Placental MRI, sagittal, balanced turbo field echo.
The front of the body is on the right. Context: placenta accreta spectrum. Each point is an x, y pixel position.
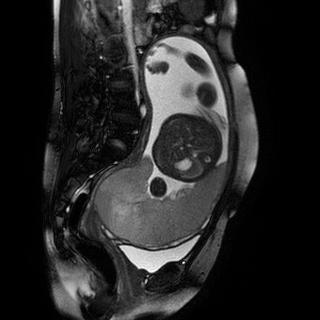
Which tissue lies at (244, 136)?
Subcutaneous fat.
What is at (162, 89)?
Amniotic fluid.
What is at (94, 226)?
Cervix.
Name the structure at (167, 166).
Fetal trunk.
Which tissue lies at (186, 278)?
Pubic bone.